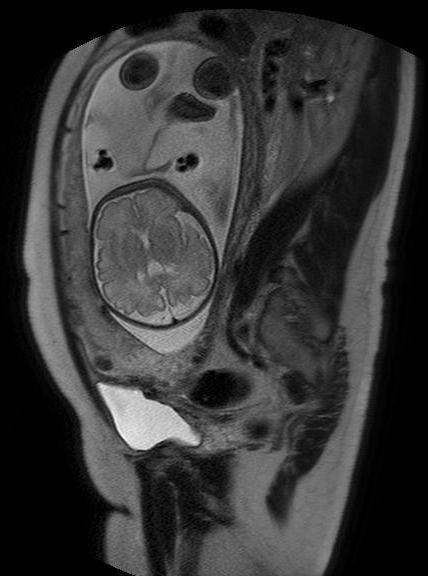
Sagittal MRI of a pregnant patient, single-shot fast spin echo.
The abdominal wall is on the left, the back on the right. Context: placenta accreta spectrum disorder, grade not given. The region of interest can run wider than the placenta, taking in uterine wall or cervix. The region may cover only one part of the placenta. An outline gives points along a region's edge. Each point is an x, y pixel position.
Region of interest for placenta accreta: outline (73, 106) (81, 109) (80, 157) (86, 193) (83, 233) (96, 294) (123, 330) (165, 356) (197, 343) (211, 327) (194, 373) (168, 388) (115, 382) (106, 376) (90, 364) (70, 322) (54, 239) (54, 219) (63, 132).
- From top to bottom the region covers roughly 50% of the picture.
- At its thickest the region measures about 15% of its long extent.